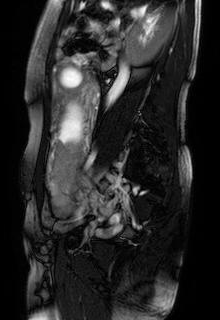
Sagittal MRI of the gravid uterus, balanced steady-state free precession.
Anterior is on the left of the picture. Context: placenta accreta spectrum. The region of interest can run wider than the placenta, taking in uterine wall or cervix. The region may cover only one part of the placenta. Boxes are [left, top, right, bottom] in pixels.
Region of interest for placenta accreta: box [46, 138, 89, 217].
- The region is at most about 45% as thick as it is long.
- From top to bottom the region covers roughly 25% of the picture.